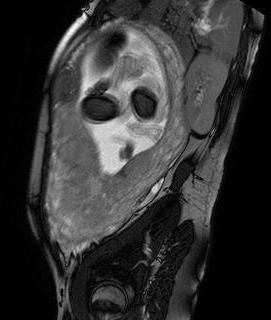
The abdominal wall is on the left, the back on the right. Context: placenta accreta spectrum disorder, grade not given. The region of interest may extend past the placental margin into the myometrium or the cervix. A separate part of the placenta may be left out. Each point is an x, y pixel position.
MRI of the pelvis in pregnancy, sagittal plane, balanced steady-state free precession.
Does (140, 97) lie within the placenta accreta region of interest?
No, it is outside.
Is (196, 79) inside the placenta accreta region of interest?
No.
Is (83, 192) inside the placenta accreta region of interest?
Yes, it lies within the region.